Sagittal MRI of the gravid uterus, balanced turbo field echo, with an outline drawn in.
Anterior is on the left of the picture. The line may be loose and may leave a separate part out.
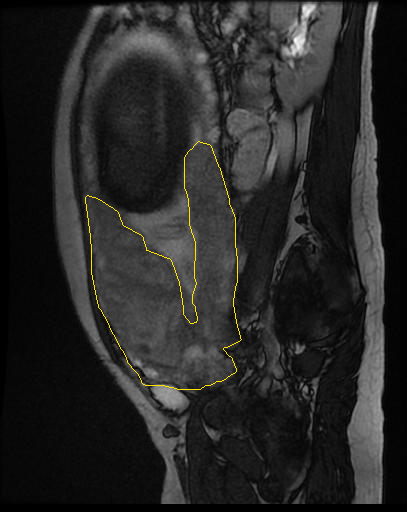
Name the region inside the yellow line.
The placenta accreta region of interest. From top to bottom the region covers roughly 50% of the picture. It takes up about 10% of the picture's area.